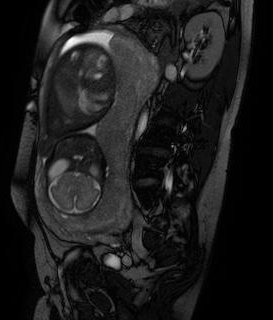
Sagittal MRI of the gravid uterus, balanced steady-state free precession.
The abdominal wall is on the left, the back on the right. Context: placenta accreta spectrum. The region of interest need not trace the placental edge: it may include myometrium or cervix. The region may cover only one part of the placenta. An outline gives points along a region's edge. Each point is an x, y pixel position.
Position of the placenta accreta region of interest: outline 122,24 159,59 158,86 143,107 132,144 130,221 119,240 112,243 66,241 59,234 64,223 90,215 105,194 108,166 97,129 118,98 111,38.
Measurements: The region is at most about 20% as thick as it is long. It fills about 9% of the picture.